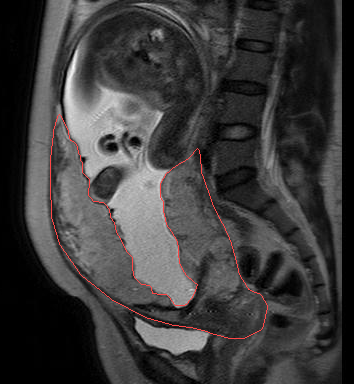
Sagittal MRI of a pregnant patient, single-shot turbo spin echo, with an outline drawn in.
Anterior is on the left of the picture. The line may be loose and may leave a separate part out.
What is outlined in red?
The placental region of interest. It spans about 55% of the picture's height.